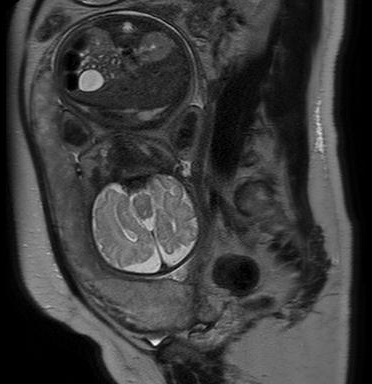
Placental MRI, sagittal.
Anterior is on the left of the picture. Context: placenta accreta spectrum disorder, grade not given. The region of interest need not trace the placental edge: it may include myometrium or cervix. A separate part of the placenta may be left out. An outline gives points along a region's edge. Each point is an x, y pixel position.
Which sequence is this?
Single-shot TSE.
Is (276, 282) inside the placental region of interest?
No.
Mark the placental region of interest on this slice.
Placental region of interest: outline (50, 49) (50, 78) (57, 100) (56, 120) (73, 168) (92, 260) (107, 275) (121, 280) (195, 283) (193, 318) (180, 329) (161, 334) (142, 332) (117, 319) (90, 295) (68, 263) (35, 142) (31, 109) (30, 92) (37, 65) (44, 52).